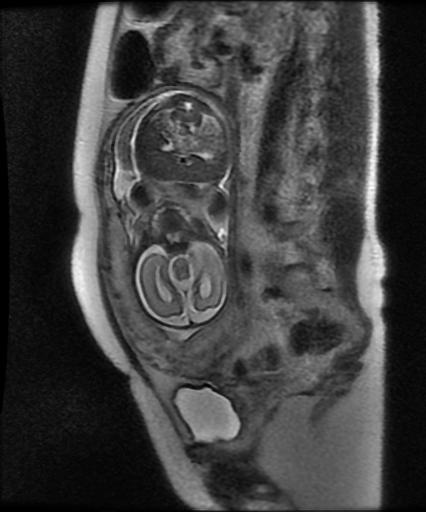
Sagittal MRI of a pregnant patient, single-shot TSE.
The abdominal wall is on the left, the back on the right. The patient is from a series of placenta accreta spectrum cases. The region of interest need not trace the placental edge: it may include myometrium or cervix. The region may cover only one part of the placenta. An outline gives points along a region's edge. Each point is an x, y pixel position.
Measurements: The region of interest for placenta accreta fills about 3% of the picture. From top to bottom the region covers roughly 35% of the picture.
Region of interest for placenta accreta: outline 106,192 116,208 124,237 131,294 143,318 165,336 185,340 212,327 234,293 236,277 242,305 242,334 211,374 201,378 190,376 148,358 121,320 108,286 104,228.